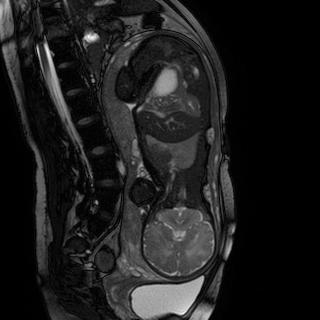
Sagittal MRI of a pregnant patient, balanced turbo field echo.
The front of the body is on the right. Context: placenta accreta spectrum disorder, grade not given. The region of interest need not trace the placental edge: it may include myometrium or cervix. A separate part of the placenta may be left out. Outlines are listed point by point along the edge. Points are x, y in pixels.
- The region of interest for placenta accreta fills about 5% of the picture.
Region of interest for placenta accreta: outline 134,35 118,47 106,65 101,93 109,129 126,166 120,231 121,251 117,257 117,270 103,277 110,301 123,297 138,282 159,281 157,275 142,260 138,249 138,213 127,197 136,166 130,153 132,125 127,108 114,93 115,73 122,58 135,43.